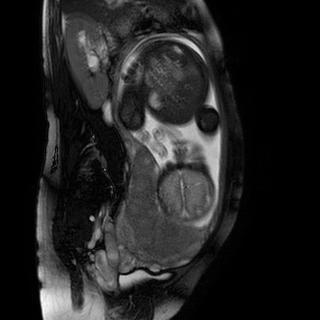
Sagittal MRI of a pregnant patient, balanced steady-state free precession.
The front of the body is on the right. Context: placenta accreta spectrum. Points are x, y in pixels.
Maternal bowel: (122, 27).
Fetal trunk: (174, 73).
Umbilical cord: (165, 142).
Placenta: (139, 186) and (143, 232).
Fetal brain: (182, 187).
Hip bone: (76, 196).